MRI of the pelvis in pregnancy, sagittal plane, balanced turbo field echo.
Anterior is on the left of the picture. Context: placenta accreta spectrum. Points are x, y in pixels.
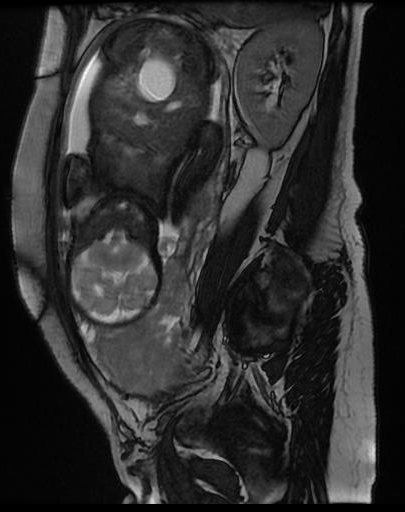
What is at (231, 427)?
Femoral head.
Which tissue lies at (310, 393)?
Gluteal muscle.
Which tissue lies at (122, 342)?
Placenta.
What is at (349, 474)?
Subcutaneous fat.
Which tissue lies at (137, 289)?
Fetal brain.